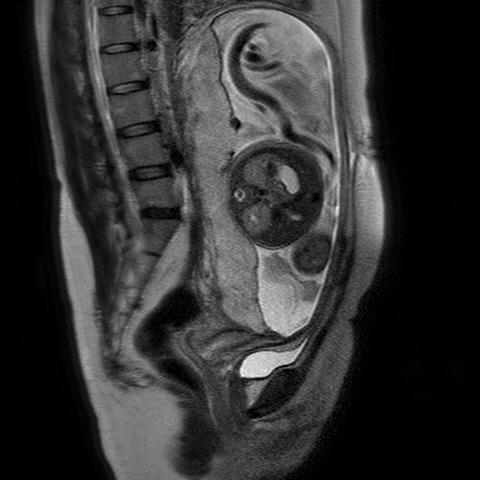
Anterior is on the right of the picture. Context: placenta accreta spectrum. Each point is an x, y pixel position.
Sagittal MRI of the gravid uterus, single-shot turbo spin echo (ssh-TSE).
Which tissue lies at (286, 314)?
Amniotic fluid.
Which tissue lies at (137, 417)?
Subcutaneous fat.
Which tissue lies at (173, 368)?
Rectum or sigmoid colon.
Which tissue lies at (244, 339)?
Cervix.